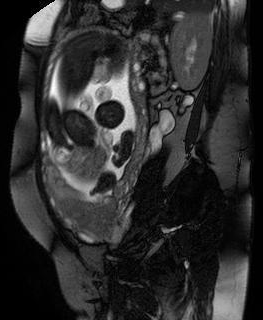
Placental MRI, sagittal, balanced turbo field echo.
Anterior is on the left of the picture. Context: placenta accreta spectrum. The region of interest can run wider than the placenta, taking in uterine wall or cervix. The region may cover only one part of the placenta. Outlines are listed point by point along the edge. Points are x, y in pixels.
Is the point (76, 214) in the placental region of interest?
Yes, it lies within the region.
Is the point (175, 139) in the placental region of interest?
No.
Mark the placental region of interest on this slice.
Placental region of interest: outline (139, 157) (138, 175) (129, 194) (126, 221) (117, 242) (103, 240) (88, 244) (80, 240) (55, 213) (48, 201) (47, 189) (66, 198) (85, 199) (97, 204) (116, 195) (117, 183).